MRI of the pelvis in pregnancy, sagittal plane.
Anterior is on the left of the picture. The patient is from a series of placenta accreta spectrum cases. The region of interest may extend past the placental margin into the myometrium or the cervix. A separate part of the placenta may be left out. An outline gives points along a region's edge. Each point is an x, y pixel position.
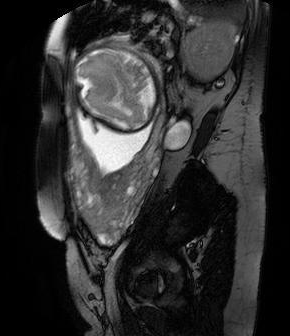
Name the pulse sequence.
Balanced SSFP.
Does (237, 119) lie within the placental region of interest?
No, it is outside.
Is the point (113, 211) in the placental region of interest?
Yes, it is inside.
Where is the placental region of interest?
Placental region of interest: outline (72, 126) (101, 175) (121, 167) (143, 147) (157, 143) (159, 165) (140, 212) (108, 245) (99, 239) (73, 199) (67, 178).